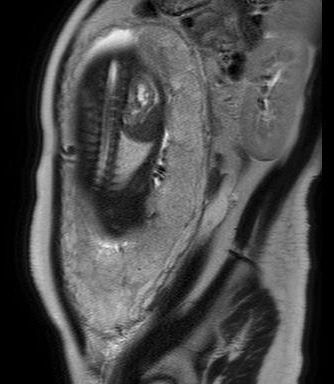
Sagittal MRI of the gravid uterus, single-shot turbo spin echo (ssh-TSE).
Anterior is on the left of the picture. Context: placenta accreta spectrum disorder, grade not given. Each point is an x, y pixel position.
Position of the maternal kidney: (264, 140).
Position of the placenta: (156, 230).
Position of the iliopsoas muscle: (170, 329).
Position of the gluteal muscle: (250, 361).